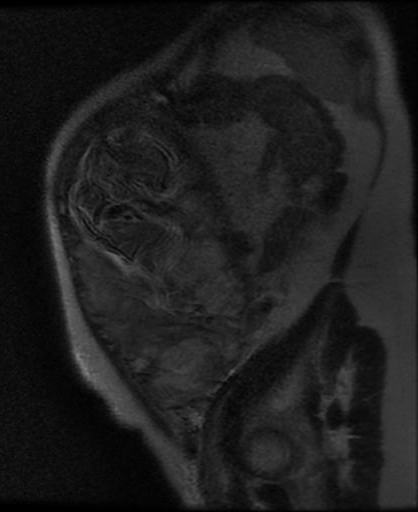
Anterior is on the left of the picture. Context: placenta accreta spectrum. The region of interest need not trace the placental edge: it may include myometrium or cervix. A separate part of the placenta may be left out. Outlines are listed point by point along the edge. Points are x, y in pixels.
Sagittal MRI of a pregnant patient, single-shot turbo spin echo.
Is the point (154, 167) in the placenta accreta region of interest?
No, it lies outside the region.
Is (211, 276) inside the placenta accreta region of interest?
Yes.
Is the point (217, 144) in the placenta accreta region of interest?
No.
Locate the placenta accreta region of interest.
Placenta accreta region of interest: outline (205, 186) (237, 254) (253, 302) (254, 331) (238, 367) (181, 405) (159, 400) (101, 342) (72, 272) (72, 251) (99, 253) (153, 306) (183, 313) (174, 265) (191, 234) (182, 213) (188, 193).